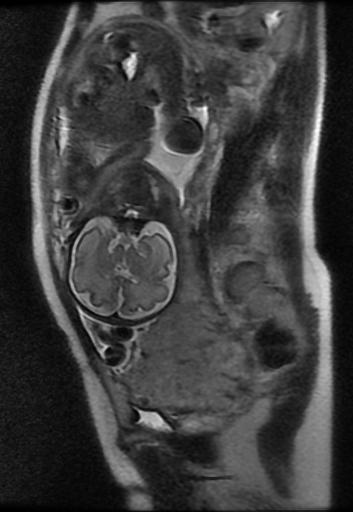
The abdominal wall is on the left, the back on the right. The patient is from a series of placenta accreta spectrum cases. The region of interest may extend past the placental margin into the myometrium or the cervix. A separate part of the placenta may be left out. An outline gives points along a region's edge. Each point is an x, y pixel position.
Sagittal MRI of the gravid uterus, single-shot fast spin echo.
From top to bottom the region of interest for placenta accreta covers roughly 60% of the picture. It is at most about 35% as thick as it is long.
Position of the region of interest for placenta accreta: outline (209, 113) (218, 137) (206, 208) (209, 272) (224, 315) (249, 357) (251, 398) (233, 411) (197, 410) (185, 420) (168, 421) (123, 385) (121, 372) (138, 367) (139, 341) (178, 294) (184, 276) (185, 197) (196, 173).